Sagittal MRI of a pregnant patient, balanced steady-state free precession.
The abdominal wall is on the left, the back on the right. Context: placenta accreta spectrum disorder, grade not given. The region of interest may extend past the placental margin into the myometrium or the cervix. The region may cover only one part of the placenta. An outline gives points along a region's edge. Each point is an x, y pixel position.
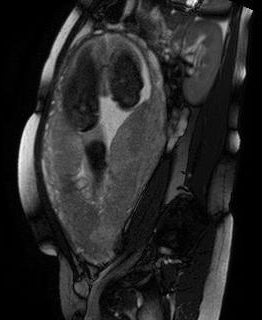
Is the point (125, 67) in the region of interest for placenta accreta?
No.
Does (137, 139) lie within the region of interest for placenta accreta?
Yes, it is inside.
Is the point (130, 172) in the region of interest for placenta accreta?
Yes, it lies within the region.
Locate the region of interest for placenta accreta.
Region of interest for placenta accreta: outline 156,98 164,98 167,143 119,233 114,259 98,266 68,242 42,179 48,121 59,110 65,124 79,135 81,163 72,179 78,193 99,213 107,193 115,133 127,116.